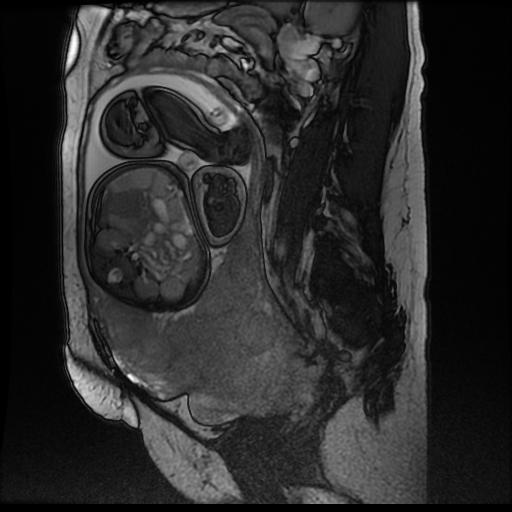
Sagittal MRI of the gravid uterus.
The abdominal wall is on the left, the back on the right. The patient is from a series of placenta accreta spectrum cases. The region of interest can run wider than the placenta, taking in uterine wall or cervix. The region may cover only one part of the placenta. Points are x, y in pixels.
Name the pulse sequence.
Balanced turbo field echo.
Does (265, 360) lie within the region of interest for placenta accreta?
Yes, it lies within the region.
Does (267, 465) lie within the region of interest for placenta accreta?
No, it is outside.
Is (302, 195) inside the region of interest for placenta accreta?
No.